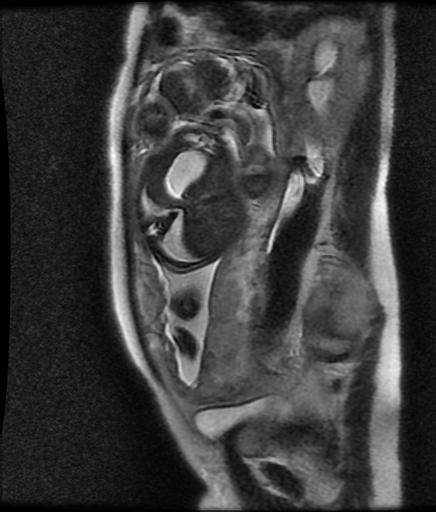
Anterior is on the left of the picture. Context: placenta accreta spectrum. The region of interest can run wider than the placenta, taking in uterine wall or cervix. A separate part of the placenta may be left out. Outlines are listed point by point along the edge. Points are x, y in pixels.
Placental MRI, sagittal, single-shot fast spin echo.
Region of interest for placenta accreta: outline 277,206 257,314 256,385 238,400 194,402 212,322 211,295 217,273 242,243 253,217.
The region takes up about 4% of the picture's area. At its thickest the region measures about 25% of its long extent.